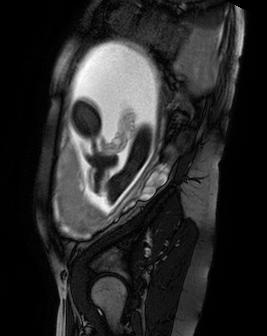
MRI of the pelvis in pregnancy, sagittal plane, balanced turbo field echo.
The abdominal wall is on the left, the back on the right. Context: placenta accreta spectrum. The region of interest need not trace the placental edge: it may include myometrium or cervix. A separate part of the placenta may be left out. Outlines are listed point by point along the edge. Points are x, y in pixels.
The placenta accreta region of interest takes up about 3% of the picture's area. It is at most about 35% as thick as it is long.
Placenta accreta region of interest: outline 63,130 67,132 86,198 107,215 115,216 113,222 86,238 68,237 53,216 52,194.